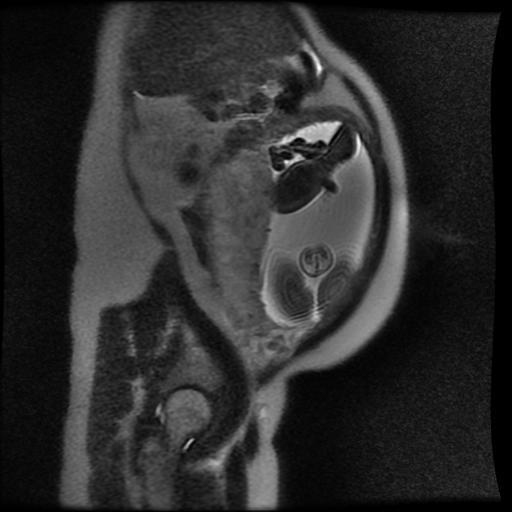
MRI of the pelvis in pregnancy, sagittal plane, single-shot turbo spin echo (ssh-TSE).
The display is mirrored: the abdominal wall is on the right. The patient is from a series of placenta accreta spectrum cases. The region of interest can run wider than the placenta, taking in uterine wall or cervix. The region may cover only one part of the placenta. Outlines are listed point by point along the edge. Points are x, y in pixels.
The region of interest for placenta accreta is at most about 30% as thick as it is long. It spans about 45% of the picture's height.
Position of the region of interest for placenta accreta: outline 253,132 223,149 212,162 203,188 212,274 230,323 250,346 298,349 312,329 280,330 269,322 257,301 257,260 270,213 272,177.